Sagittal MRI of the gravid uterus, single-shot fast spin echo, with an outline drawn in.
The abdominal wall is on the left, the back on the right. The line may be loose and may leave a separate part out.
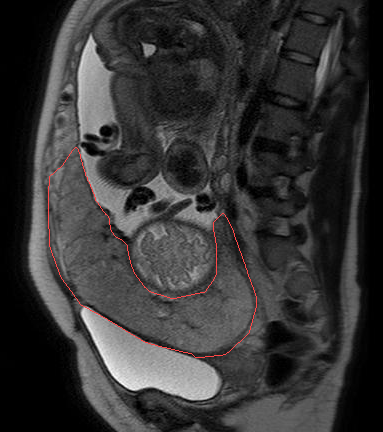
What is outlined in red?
The placenta accreta region of interest. From top to bottom the region covers roughly 50% of the picture.